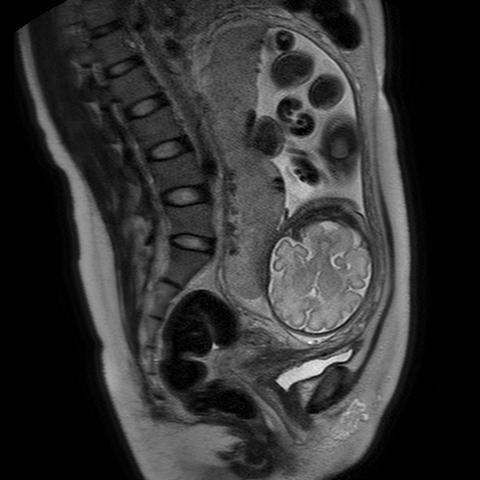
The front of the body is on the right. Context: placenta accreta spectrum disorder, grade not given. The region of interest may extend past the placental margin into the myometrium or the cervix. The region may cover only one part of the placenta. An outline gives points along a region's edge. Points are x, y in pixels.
Sagittal MRI of a pregnant patient, single-shot turbo spin echo (ssh-TSE).
Placenta accreta region of interest: outline (254, 9) (221, 19) (190, 49) (192, 78) (223, 158) (220, 285) (235, 307) (267, 319) (259, 272) (282, 191) (272, 166) (244, 147) (254, 63) (266, 27) (266, 10).
The region is at most about 20% as thick as it is long. It fills about 6% of the picture.